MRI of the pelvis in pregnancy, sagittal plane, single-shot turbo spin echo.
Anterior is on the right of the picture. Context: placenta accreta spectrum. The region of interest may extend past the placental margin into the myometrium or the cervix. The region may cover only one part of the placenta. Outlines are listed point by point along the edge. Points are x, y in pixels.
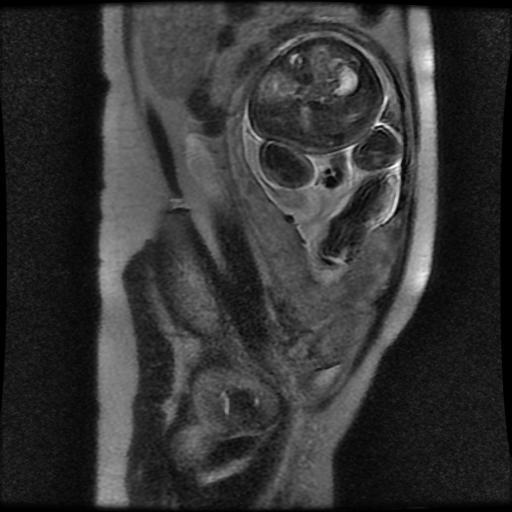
Position of the placental region of interest: outline (232, 151) (237, 198) (275, 273) (270, 367) (290, 386) (301, 386) (346, 359) (389, 284) (405, 206) (374, 228) (335, 282) (318, 283) (296, 226).
The region takes up about 6% of the picture's area. From top to bottom the region covers roughly 45% of the picture.